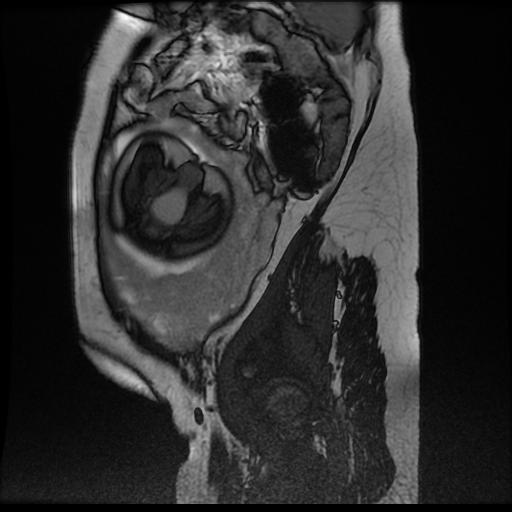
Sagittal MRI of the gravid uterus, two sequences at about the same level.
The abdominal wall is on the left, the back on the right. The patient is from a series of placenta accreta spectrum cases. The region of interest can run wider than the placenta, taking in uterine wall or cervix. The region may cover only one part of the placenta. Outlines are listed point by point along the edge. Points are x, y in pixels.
Image 1, BTFE (balanced gradient echo): region of interest for placenta accreta, outline 197,131 238,155 254,188 284,209 274,226 270,260 249,283 235,315 205,332 195,347 178,351 159,341 121,294 98,223 99,187 103,171 107,225 140,266 163,276 202,270 220,248 236,203 218,159 195,141.
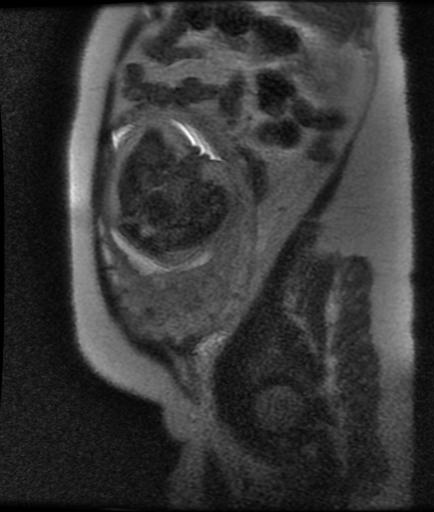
Image 2, single-shot TSE: region of interest, outline 248,188 255,238 248,290 213,332 186,346 150,343 121,315 105,268 100,207 124,258 140,274 156,276 210,264 213,246 238,217.